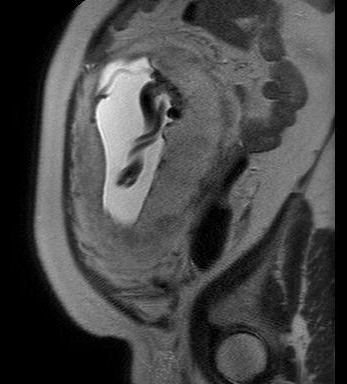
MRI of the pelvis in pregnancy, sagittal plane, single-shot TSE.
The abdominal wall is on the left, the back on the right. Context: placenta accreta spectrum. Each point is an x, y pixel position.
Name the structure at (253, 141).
Maternal bowel.
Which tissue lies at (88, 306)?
Subcutaneous fat.
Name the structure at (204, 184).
Myometrium.
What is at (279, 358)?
Gluteal muscle.
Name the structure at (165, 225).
Placenta.